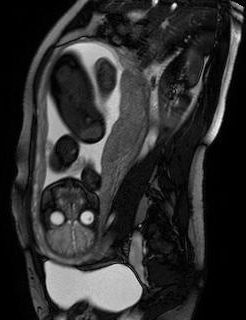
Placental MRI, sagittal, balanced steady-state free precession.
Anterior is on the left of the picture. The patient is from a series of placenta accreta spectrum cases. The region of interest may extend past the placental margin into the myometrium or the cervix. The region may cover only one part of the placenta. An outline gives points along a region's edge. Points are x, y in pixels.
Position of the placenta accreta region of interest: outline (121, 51) (130, 55) (146, 82) (148, 120) (144, 137) (120, 179) (99, 246) (102, 157) (120, 116) (124, 72).
The region spans about 60% of the picture's height.